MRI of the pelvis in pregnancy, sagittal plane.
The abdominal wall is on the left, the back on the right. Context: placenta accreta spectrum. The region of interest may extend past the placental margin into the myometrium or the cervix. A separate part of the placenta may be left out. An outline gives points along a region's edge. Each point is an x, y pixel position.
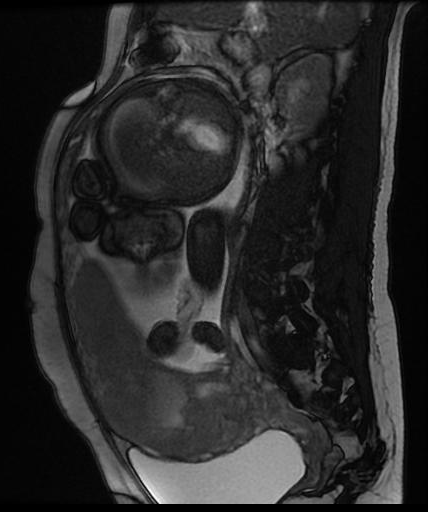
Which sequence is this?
Balanced SSFP.
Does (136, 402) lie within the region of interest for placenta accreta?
Yes, it is inside.
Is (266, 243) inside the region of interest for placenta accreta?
No.
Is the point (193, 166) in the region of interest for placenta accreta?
No, it lies outside the region.
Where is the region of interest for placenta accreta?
Region of interest for placenta accreta: outline 88,258 108,274 160,365 209,372 233,354 303,415 298,434 266,430 191,462 154,457 118,436 92,394 70,320 69,291.